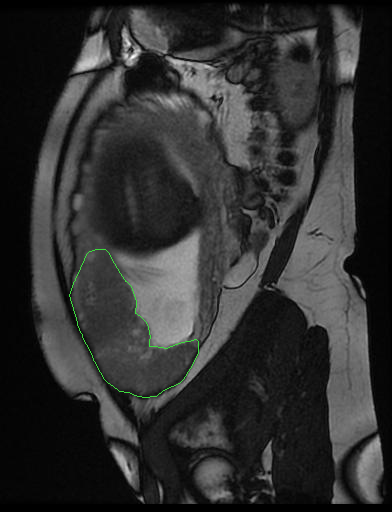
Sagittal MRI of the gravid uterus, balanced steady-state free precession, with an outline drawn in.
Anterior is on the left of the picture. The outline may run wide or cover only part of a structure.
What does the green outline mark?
The placental region of interest. It spans about 30% of the picture's height.